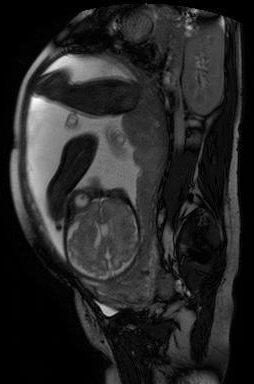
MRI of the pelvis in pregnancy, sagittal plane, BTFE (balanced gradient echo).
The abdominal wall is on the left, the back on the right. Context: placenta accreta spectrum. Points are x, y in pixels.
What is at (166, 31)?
Maternal bowel.
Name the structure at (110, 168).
Amniotic fluid.
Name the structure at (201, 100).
Maternal kidney.
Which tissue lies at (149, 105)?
Placenta.
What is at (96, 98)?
Fetal limb.